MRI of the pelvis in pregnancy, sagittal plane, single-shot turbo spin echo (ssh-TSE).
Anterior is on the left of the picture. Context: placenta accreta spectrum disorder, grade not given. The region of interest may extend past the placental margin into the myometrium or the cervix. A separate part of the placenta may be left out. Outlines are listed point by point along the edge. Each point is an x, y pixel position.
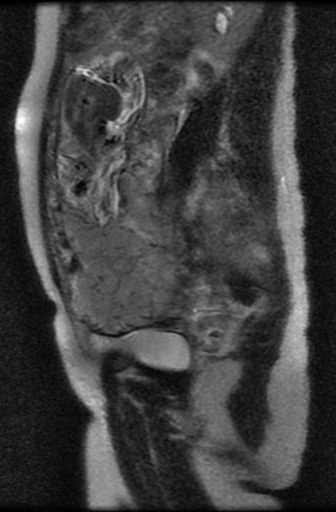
The placental region of interest spans about 35% of the picture's height.
Position of the placental region of interest: outline 130,170 174,218 189,244 189,259 214,279 232,310 236,326 230,338 212,348 154,326 106,334 69,308 48,218 52,192 91,222 106,225 118,212 115,183.